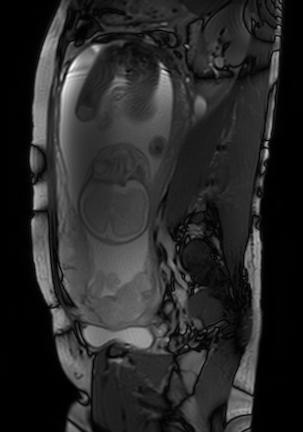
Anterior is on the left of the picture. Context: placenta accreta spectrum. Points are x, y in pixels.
MRI of the pelvis in pregnancy, sagittal plane, BTFE (balanced gradient echo).
Position of the iliopsoas muscle: (201, 142).
Position of the fetal brain: (112, 207).
Position of the maternal bowel: (213, 217).
Position of the placenta: (73, 232).
Position of the amniotic fluid: (128, 262).